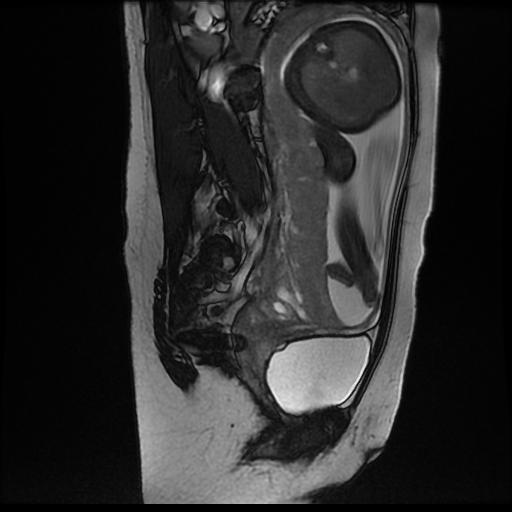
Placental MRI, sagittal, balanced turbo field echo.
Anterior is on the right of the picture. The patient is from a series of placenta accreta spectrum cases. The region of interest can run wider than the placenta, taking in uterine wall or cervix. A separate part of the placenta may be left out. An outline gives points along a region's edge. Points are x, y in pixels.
Placental region of interest: outline (272, 80) (263, 80) (261, 128) (272, 173) (273, 208) (265, 252) (245, 279) (247, 295) (256, 301) (242, 308) (232, 322) (233, 333) (248, 338) (247, 353) (263, 358) (284, 342) (346, 334) (325, 293) (326, 178) (320, 152) (292, 101).
- The region takes up about 6% of the picture's area.
- It spans about 55% of the picture's height.